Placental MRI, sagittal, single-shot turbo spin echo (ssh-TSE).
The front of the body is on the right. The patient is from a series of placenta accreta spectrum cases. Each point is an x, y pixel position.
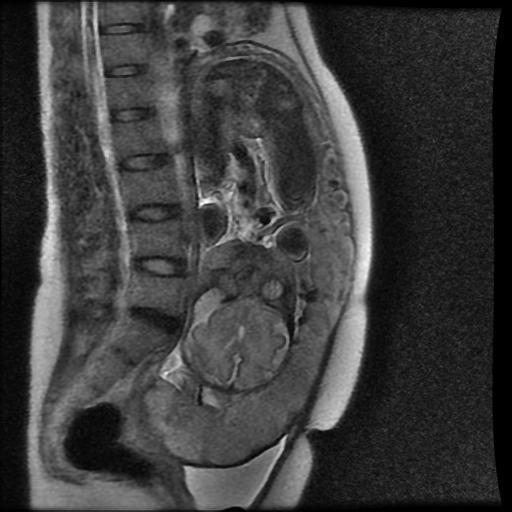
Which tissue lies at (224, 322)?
Fetal brain.
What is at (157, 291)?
Maternal vertebral body.
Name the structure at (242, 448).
Placenta.
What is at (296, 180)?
Fetal trunk.
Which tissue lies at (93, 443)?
Rectum or sigmoid colon.